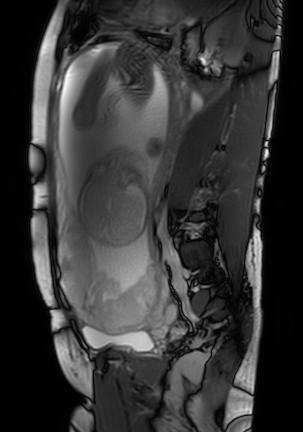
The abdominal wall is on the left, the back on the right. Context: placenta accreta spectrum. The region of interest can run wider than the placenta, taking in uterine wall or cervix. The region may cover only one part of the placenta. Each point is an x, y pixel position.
Sagittal MRI of the gravid uterus, balanced turbo field echo.
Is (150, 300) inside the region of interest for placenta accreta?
Yes, it is inside.
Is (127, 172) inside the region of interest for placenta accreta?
No, it is outside.